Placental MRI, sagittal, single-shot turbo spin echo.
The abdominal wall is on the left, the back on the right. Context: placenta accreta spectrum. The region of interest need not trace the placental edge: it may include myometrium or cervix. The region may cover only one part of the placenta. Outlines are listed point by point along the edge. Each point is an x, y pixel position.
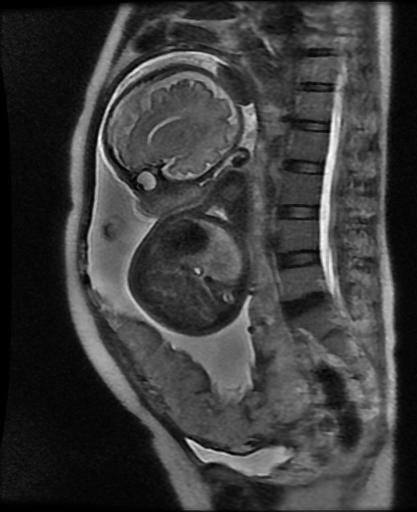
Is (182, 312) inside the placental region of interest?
No.
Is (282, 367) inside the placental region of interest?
Yes, it lies within the region.
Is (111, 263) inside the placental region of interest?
No, it is outside.
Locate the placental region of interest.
Placental region of interest: outline 263,133 269,180 268,267 284,322 305,355 315,401 310,427 295,438 239,455 206,447 172,424 100,325 88,294 97,304 150,325 169,349 187,354 216,398 246,398 257,364 249,317 254,297 249,201.